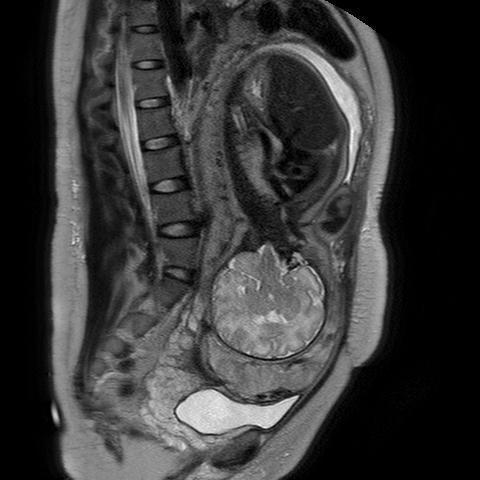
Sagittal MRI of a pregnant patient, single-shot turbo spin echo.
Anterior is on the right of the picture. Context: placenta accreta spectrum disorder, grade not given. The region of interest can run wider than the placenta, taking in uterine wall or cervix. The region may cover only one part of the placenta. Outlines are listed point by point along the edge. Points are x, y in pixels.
The placental region of interest takes up about 6% of the picture's area.
Position of the placental region of interest: outline 223,68 199,113 193,145 201,202 212,219 192,295 180,310 162,356 192,390 217,384 235,397 270,402 310,384 319,374 339,330 342,283 339,277 326,331 310,351 295,359 255,364 220,349 209,335 204,298 229,233 216,144 225,83.